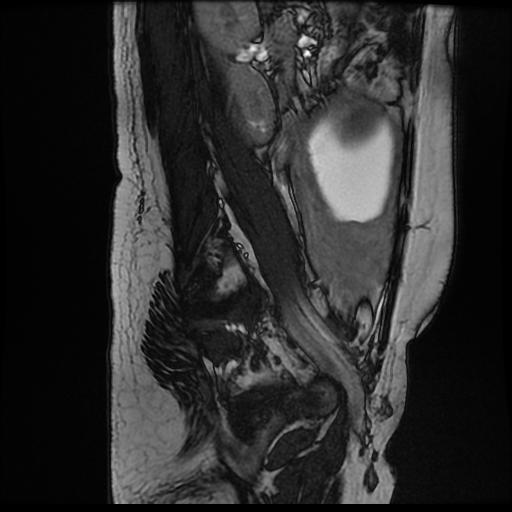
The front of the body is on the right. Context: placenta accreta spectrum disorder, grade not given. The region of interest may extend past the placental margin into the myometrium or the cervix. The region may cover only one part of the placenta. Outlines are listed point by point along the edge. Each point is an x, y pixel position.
Sagittal MRI of the gravid uterus, balanced steady-state free precession, slices from one side toward the other.
Image 1: placenta accreta region of interest, outline 389,209 363,225 317,214 305,222 308,261 329,301 350,306 386,281 397,234.
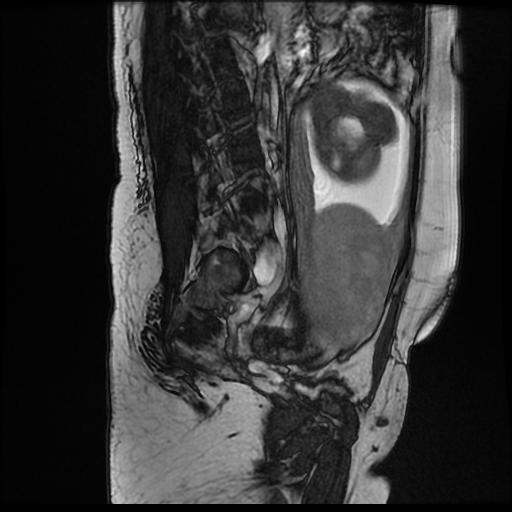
Image 2: region of interest, outline 343,205 305,210 297,248 303,315 314,339 340,353 364,342 377,326 404,234 404,213 381,227.
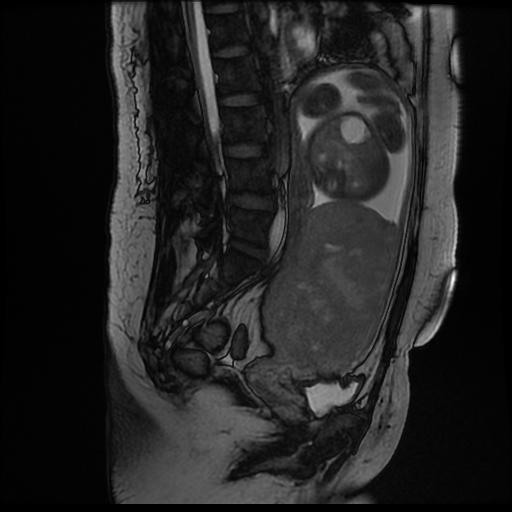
Image 3: region of interest, outline 347,202 289,214 281,263 260,309 263,336 288,372 339,377 351,371 375,343 388,310 406,230.
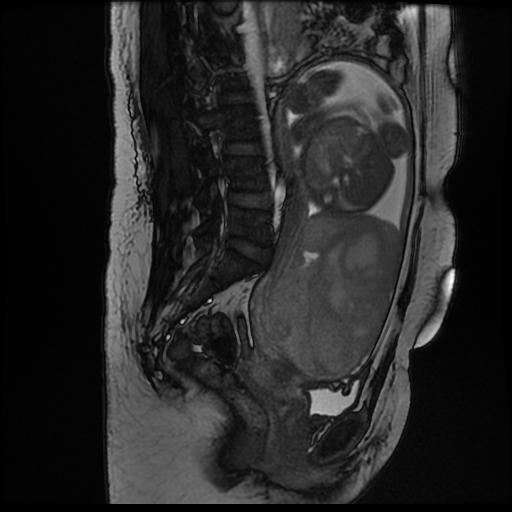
Image 4: region of interest, outline 287,202 273,260 249,297 253,350 243,368 259,392 284,401 304,385 364,366 396,286 405,239 384,220 328,213 304,218.
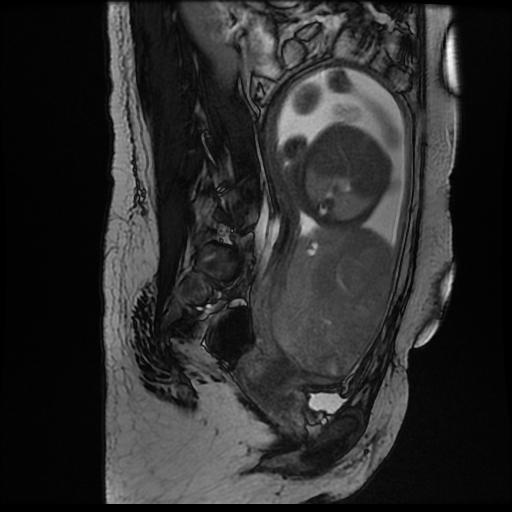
Image 5: region of interest, outline 291,217 253,289 258,340 239,374 239,385 270,408 282,408 302,387 332,385 357,368 383,324 401,256 361,230 318,228 300,237.
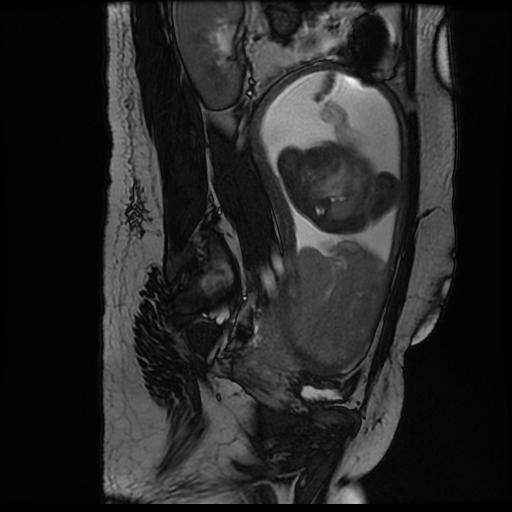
Image 6: region of interest, outline 346,242 328,257 304,249 287,263 275,301 281,332 309,374 339,376 351,369 371,344 387,296 394,267.
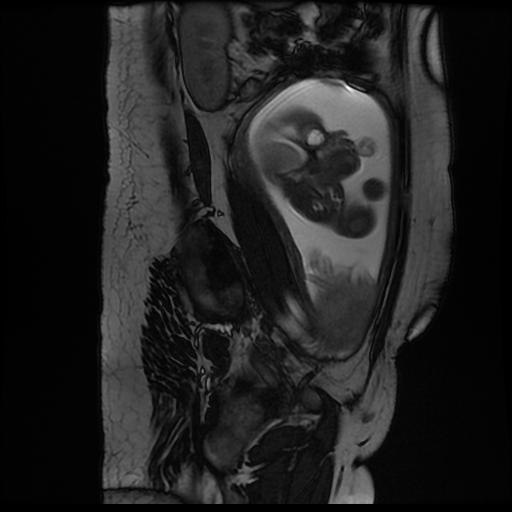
Image 7: region of interest, outline 370,281 343,282 318,293 307,322 308,343 315,355 336,357 352,353 360,345 381,287.